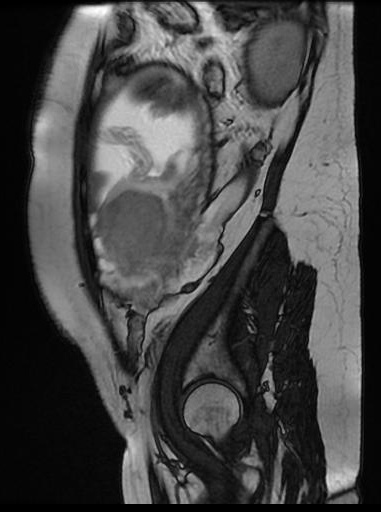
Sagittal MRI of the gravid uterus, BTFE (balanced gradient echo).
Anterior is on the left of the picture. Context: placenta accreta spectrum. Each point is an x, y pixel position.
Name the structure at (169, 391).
Iliopsoas muscle.
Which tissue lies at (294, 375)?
Gluteal muscle.
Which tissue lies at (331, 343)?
Subcutaneous fat.
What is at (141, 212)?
Placenta.
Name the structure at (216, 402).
Femoral head.